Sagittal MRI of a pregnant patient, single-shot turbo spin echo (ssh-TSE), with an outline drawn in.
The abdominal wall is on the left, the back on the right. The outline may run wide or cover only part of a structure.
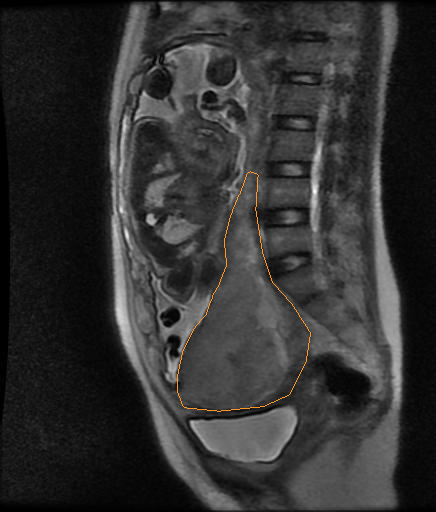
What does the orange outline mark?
The placental region of interest. It spans about 45% of the picture's height. It is at most about 45% as thick as it is long.